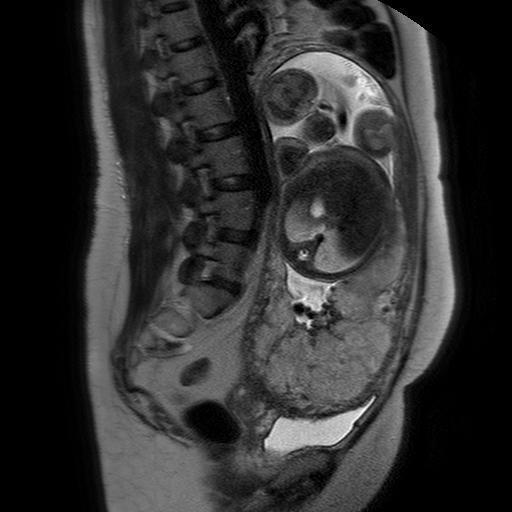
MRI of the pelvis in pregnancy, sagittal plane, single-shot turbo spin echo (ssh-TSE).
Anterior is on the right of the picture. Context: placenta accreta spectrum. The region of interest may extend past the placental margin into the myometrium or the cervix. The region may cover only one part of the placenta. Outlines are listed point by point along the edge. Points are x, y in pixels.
The placenta accreta region of interest takes up about 8% of the picture's area. It spans about 45% of the picture's height.
Placenta accreta region of interest: outline 396,190 386,242 361,272 333,290 333,320 316,331 293,316 285,268 268,237 246,327 248,378 232,396 248,425 267,430 280,413 339,414 365,404 379,388 418,291 412,230.